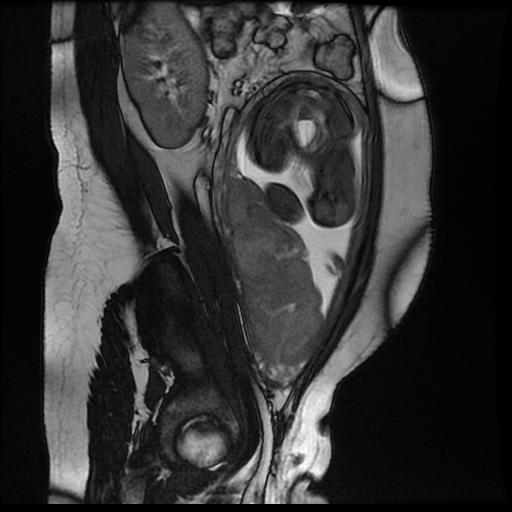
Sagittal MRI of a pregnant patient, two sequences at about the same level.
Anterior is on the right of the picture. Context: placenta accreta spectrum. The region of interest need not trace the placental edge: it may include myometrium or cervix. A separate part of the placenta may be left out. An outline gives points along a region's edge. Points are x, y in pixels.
Image 1, BTFE (balanced gradient echo): placental region of interest, outline 216,164 212,204 256,366 273,385 293,384 322,337 316,308 323,298 295,232 269,210 247,177.
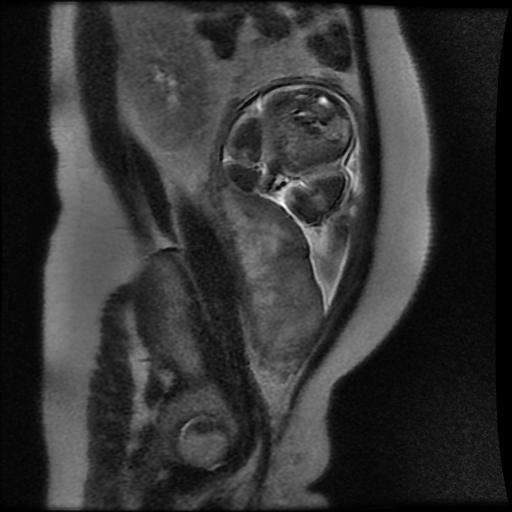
Image 2, single-shot turbo spin echo (ssh-TSE): region of interest, outline 209,178 252,348 265,366 289,372 322,327 322,302 299,231 267,197 239,194.